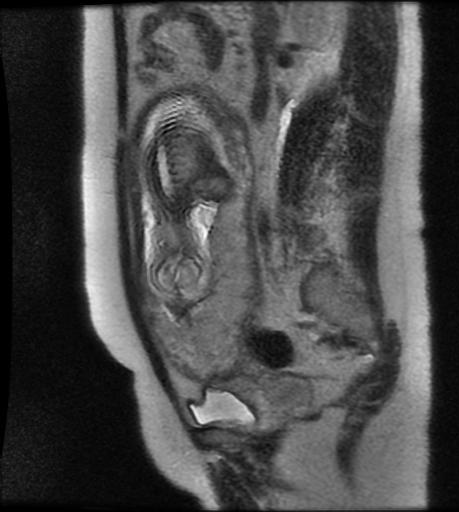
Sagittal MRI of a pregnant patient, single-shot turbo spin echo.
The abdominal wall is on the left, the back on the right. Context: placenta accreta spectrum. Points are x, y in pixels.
{"paraspinal muscle": "(367, 72)", "subcutaneous fat": "(400, 151), (98, 200) and (314, 473)", "placenta": "(248, 296)", "rectum or sigmoid colon": "(273, 350)", "gluteal muscle": "(372, 389)"}